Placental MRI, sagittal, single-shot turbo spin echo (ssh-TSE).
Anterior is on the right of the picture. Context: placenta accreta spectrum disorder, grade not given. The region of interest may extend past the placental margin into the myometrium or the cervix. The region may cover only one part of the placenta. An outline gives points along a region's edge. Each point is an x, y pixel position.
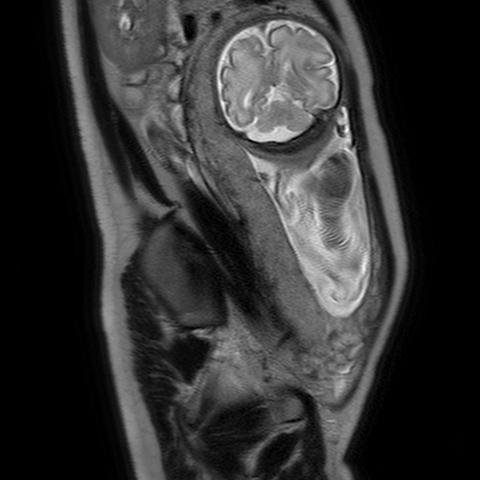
The placental region of interest fills about 6% of the picture. It spans about 75% of the picture's height.
Placental region of interest: outline 255,10 229,16 199,39 184,80 187,124 212,192 235,216 267,296 294,348 313,376 341,374 366,343 361,330 330,315 316,302 270,200 245,156 210,112 210,58 223,34.